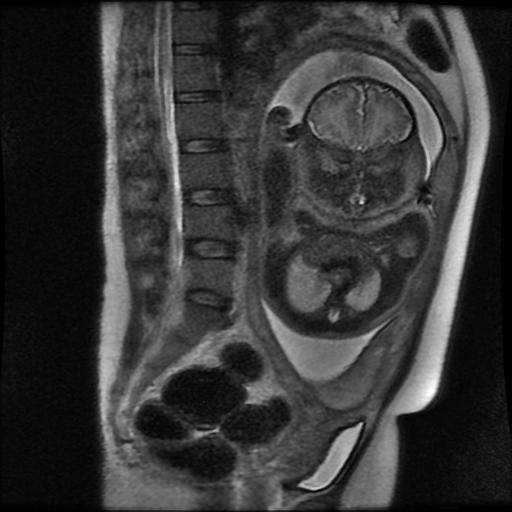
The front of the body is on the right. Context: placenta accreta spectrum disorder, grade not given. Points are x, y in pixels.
Placental MRI, sagittal, single-shot TSE.
Position of the maternal bowel: (423, 40) and (260, 66).
Position of the fetal limb: (277, 176).
Position of the myometrium: (443, 179).
Position of the fetal trunk: (315, 251).
Position of the amniotic fluid: (323, 356).
Position of the rectum or sigmoid colon: (215, 396).